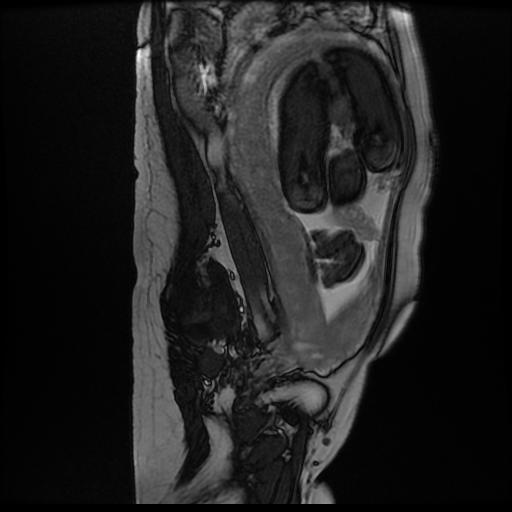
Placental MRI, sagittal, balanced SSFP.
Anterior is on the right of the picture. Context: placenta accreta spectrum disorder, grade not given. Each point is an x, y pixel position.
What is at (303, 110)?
Fetal limb.
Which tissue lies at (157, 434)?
Subcutaneous fat.
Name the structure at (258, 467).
Hip or thigh muscle.
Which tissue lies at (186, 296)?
Hip bone.
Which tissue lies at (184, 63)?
Maternal kidney.